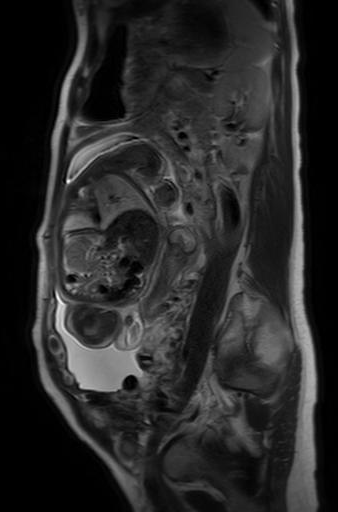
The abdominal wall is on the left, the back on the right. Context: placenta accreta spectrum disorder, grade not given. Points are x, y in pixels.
MRI of the pelvis in pregnancy, sagittal plane, single-shot TSE.
Position of the maternal bowel: (106, 104) and (212, 123).
Position of the fetal trunk: (80, 258).
Position of the iliopsoas muscle: (200, 340).
Position of the gluteal muscle: (280, 423) and (239, 472).
Position of the hip or thigh muscle: (155, 483).